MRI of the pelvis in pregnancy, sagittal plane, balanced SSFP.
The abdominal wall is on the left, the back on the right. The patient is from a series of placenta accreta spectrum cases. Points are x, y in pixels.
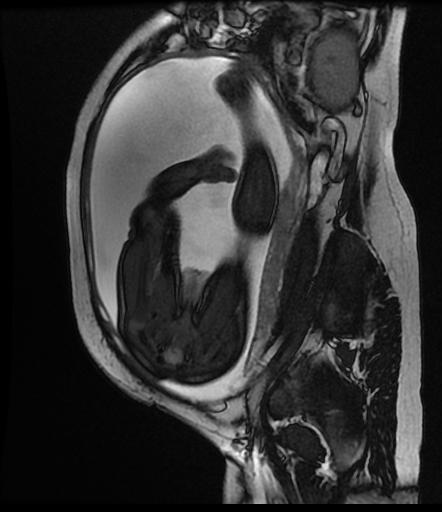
Maternal kidney: (334, 65).
Amniotic fluid: (139, 91) and (211, 228).
Subcutaneous fat: (389, 230).
Placenta: (285, 232) and (268, 300).
Gluteal muscle: (386, 322) and (378, 429).
Fetal limb: (182, 333).